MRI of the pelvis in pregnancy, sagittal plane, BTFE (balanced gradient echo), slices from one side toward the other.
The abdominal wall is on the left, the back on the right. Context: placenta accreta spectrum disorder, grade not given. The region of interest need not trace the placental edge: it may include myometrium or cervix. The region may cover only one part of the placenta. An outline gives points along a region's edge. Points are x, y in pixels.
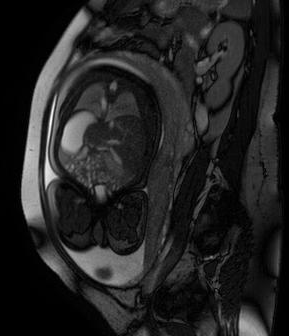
Image 1: placental region of interest, outline (163, 142) (171, 163) (169, 198) (152, 267) (144, 276) (148, 183) (151, 167).
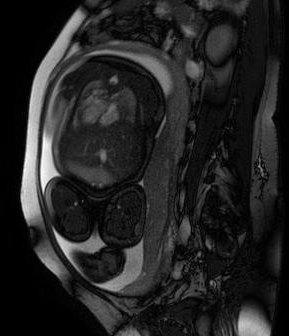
Image 2: region of interest, outline (169, 121) (180, 132) (181, 152) (162, 259) (151, 283) (141, 295) (120, 294) (137, 279) (143, 265) (148, 201) (145, 180) (161, 133).
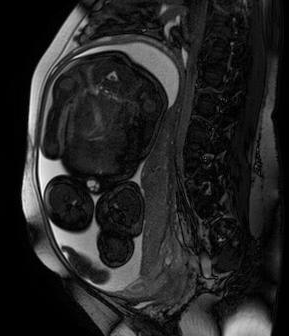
Image 3: region of interest, outline (170, 107) (179, 107) (171, 158) (173, 229) (186, 256) (184, 289) (177, 302) (166, 304) (118, 292) (134, 283) (142, 270) (146, 207) (141, 174).
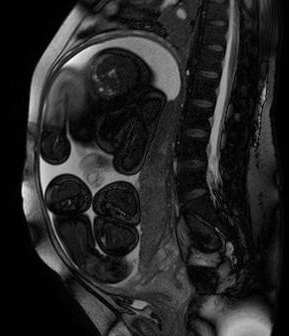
Image 4: region of interest, outline (181, 98) (179, 126) (171, 155) (171, 178) (178, 250) (188, 277) (188, 300) (178, 310) (150, 299) (131, 296) (125, 288) (140, 266) (142, 208) (139, 176) (152, 148) (165, 106) (170, 100).
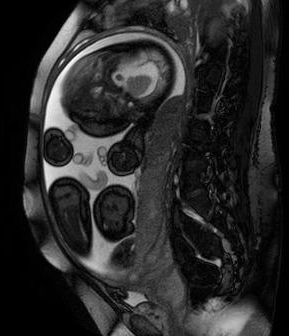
Image 5: region of interest, outline (179, 96) (192, 100) (173, 170) (168, 214) (170, 244) (186, 287) (176, 306) (162, 303) (149, 287) (125, 279) (136, 264) (139, 191) (156, 118) (167, 101).
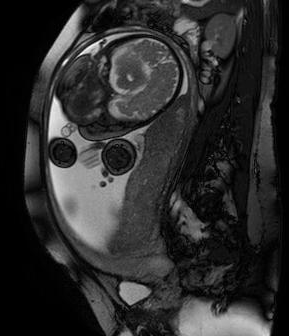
Image 6: region of interest, outline (185, 94) (197, 100) (190, 143) (164, 200) (162, 228) (170, 268) (164, 276) (121, 276) (105, 271) (109, 244) (122, 220) (128, 181) (139, 164) (145, 132).
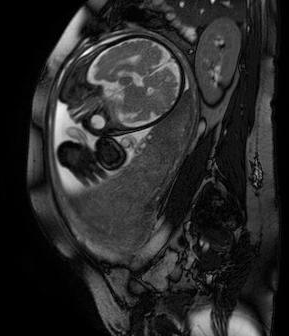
Image 7: region of interest, outline (192, 89) (197, 89) (196, 124) (149, 233) (136, 253) (132, 255) (90, 241) (70, 219) (62, 197) (89, 190) (115, 175) (133, 159) (141, 142) (175, 110) (182, 97).
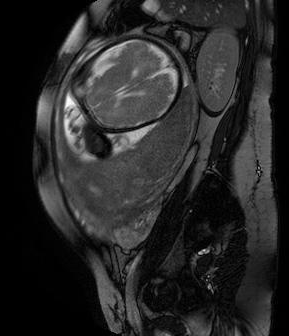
Image 8: region of interest, outline (192, 85) (198, 100) (198, 126) (158, 201) (133, 220) (112, 227) (91, 223) (66, 186) (66, 149) (89, 163) (126, 152) (149, 134) (175, 106) (183, 90).
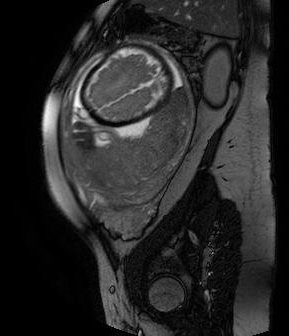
Image 9: region of interest, outline (187, 83) (195, 100) (195, 119) (188, 148) (169, 181) (144, 204) (104, 205) (89, 198) (68, 167) (61, 144) (64, 134) (69, 131) (79, 150) (109, 147) (120, 139) (138, 140) (166, 110) (174, 92).